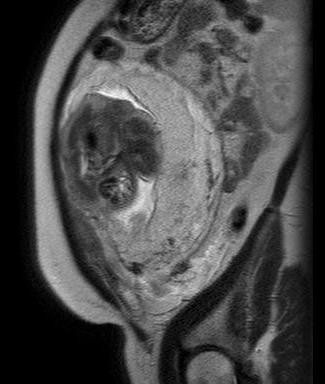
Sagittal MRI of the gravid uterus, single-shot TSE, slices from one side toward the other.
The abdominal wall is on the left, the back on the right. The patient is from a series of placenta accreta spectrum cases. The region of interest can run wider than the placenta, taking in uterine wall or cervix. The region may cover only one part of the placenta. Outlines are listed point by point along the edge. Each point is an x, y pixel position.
Image 1: placenta accreta region of interest, outline 130,64 163,70 190,88 218,139 223,171 214,212 193,256 174,278 145,279 120,263 151,217 163,162 162,135 149,106 127,90 94,87 91,76.
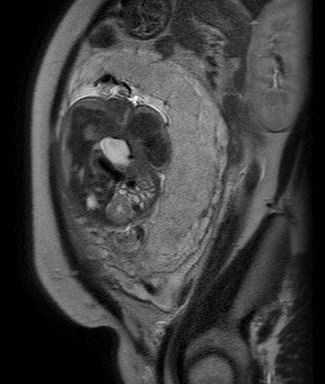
Image 2: region of interest, outline 123,48 172,59 211,93 227,134 222,191 203,257 182,280 175,304 163,311 125,292 109,270 111,260 138,252 158,214 174,150 162,103 108,72 96,81 77,83 82,63.
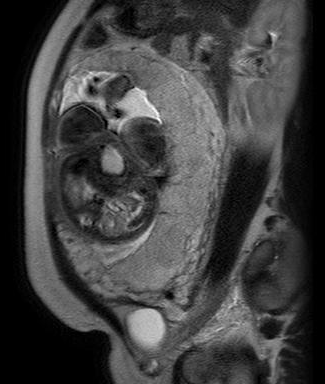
Image 3: region of interest, outline 119,48 146,52 191,73 204,84 221,117 226,155 192,304 166,308 101,292 103,272 126,261 151,233 171,168 161,117 132,73 85,65 92,56.
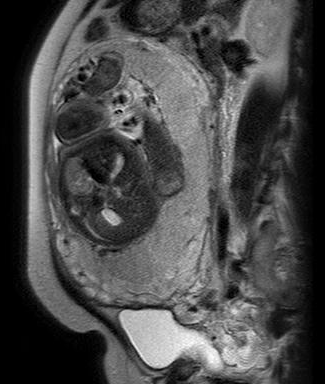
Image 4: region of interest, outline 130,36 157,39 180,51 206,79 216,110 215,284 187,307 121,307 87,296 84,269 103,254 143,237 187,184 181,149 145,83 118,48 96,52 89,46.
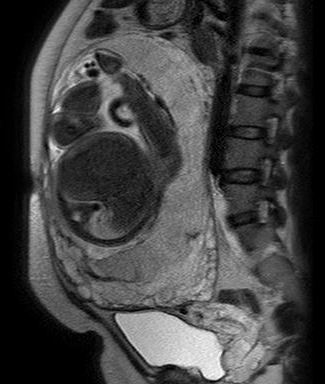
Image 5: region of interest, outline 127,32 177,47 209,84 206,177 216,279 208,300 117,311 90,300 92,264 128,251 155,229 166,193 183,166 171,114 155,90 128,69 116,50 90,44.
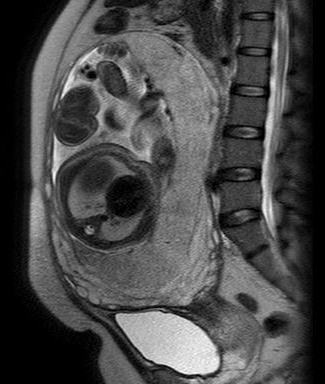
Image 6: region of interest, outline 128,30 179,43 205,69 217,92 216,144 205,174 220,234 216,294 252,317 262,332 254,348 223,348 191,319 169,309 117,311 85,300 66,281 54,255 45,200 62,233 88,252 126,253 143,245 159,226 163,187 177,163 179,136 156,82 121,37.
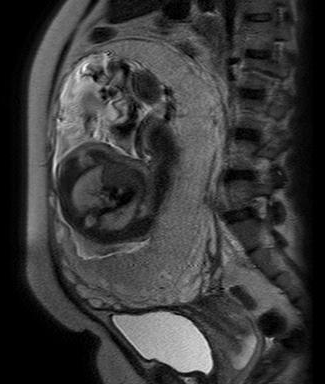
Image 7: region of interest, outline 126,37 182,52 204,67 219,90 225,128 210,203 216,230 215,289 253,320 258,349 248,372 225,361 206,328 187,311 154,306 128,313 89,306 62,281 52,251 49,216 53,212 81,257 130,254 148,244 177,190 182,158 178,113 166,82 143,64 108,51 105,45.
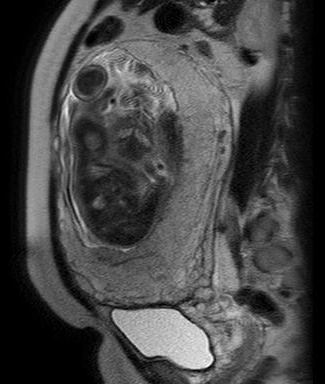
Image 8: region of interest, outline 145,38 175,42 215,76 225,92 231,126 228,161 217,199 210,283 188,301 114,307 93,300 68,271 58,235 57,201 59,189 70,222 88,246 129,253 159,230 179,188 184,127 162,75 120,41.
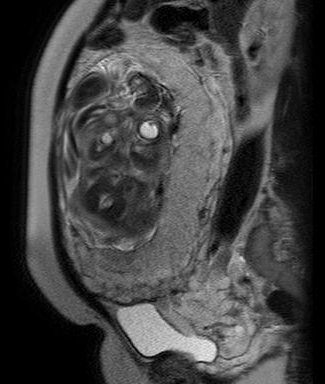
Image 9: region of interest, outline 124,50 174,53 202,70 228,109 229,148 206,275 167,299 121,305 86,287 66,251 64,228 68,221 87,247 135,252 148,244 166,213 183,119 179,93 166,77.
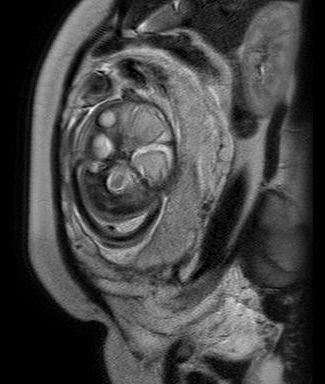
Image 10: region of interest, outline 138,48 156,48 189,67 211,92 234,144 230,172 194,267 180,280 118,276 147,245 186,165 181,106 169,80 139,57.
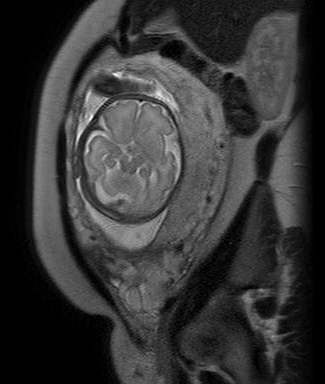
Image 11: region of interest, outline 143,54 162,55 177,63 216,96 232,155 223,195 189,265 168,291 128,310 104,277 103,259 116,249 139,252 155,242 186,169 186,136 175,93 155,74 128,68 130,58.
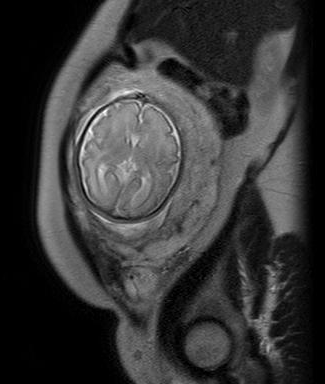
Image 12: region of interest, outline 145,71 163,83 181,85 204,104 214,119 222,150 205,221 164,268 127,264 100,237 96,223 129,237 158,228 186,171 185,138 176,118 145,89.